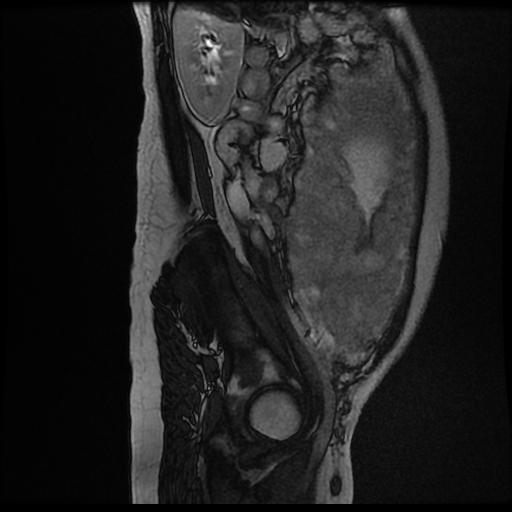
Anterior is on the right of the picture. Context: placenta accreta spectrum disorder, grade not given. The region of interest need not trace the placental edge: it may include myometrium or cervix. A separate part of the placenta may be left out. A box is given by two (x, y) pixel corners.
MRI of the pelvis in pregnancy, sagittal plane, balanced SSFP.
Placental region of interest: box (289, 96)-(418, 366).
- The region takes up about 8% of the picture's area.
- It spans about 55% of the picture's height.